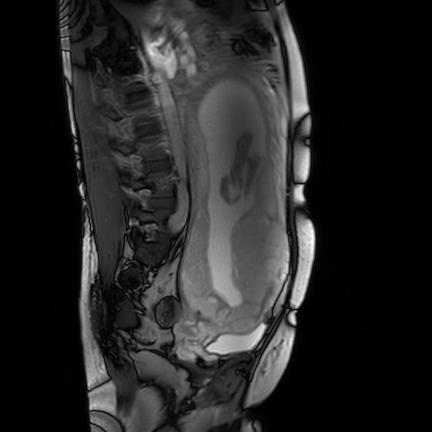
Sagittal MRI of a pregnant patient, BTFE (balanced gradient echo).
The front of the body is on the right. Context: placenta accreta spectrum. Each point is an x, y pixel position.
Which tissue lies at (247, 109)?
Amniotic fluid.
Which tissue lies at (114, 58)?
Paraspinal muscle.
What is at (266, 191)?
Placenta.
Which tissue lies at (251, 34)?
Maternal bowel.
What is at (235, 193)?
Fetal limb.